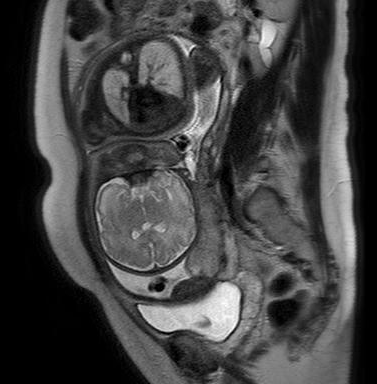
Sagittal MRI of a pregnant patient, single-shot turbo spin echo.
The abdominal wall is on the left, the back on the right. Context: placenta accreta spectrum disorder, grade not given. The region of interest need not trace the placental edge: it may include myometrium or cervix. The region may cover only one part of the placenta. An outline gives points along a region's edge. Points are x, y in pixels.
From top to bottom the region of interest for placenta accreta covers roughly 45% of the picture. It is at most about 20% as thick as it is long.
{"region of interest for placenta accreta": "outline (211, 134) (219, 145) (214, 172) (223, 225) (223, 257) (211, 288) (196, 298) (177, 301) (172, 299) (171, 290) (180, 281) (191, 278) (187, 259) (199, 239) (198, 170) (203, 140)"}